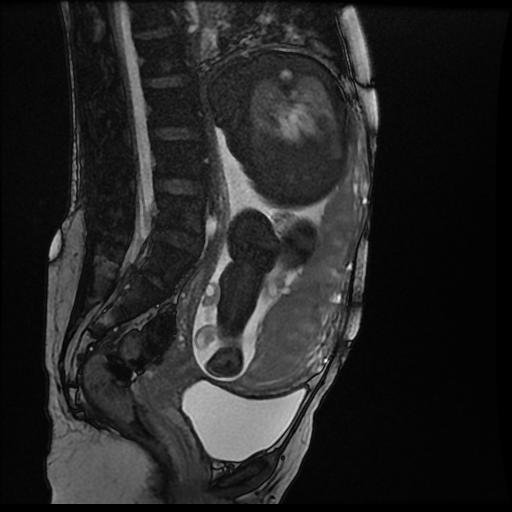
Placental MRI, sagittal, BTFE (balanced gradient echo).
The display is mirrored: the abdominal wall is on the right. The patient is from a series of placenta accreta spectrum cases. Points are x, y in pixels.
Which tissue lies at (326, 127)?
Fetal trunk.
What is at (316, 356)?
Placenta.
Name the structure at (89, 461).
Subcutaneous fat.
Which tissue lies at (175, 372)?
Cervix.
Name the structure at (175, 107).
Maternal vertebral body.